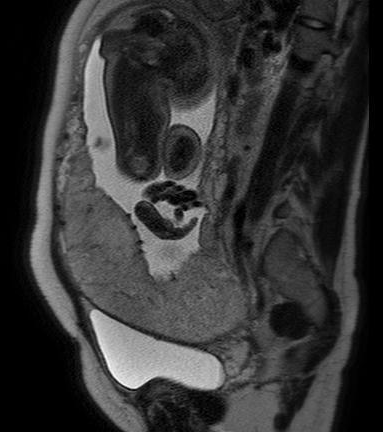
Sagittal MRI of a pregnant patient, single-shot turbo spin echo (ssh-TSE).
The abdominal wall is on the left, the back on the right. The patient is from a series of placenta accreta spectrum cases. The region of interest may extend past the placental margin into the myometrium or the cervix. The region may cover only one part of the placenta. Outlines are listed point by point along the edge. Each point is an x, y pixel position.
Placental region of interest: outline (79, 147) (90, 167) (90, 187) (122, 212) (156, 283) (180, 277) (187, 260) (199, 251) (203, 213) (212, 212) (249, 302) (247, 314) (223, 337) (196, 343) (163, 339) (103, 313) (80, 294) (58, 252) (53, 182) (53, 174).
The region spans about 45% of the picture's height.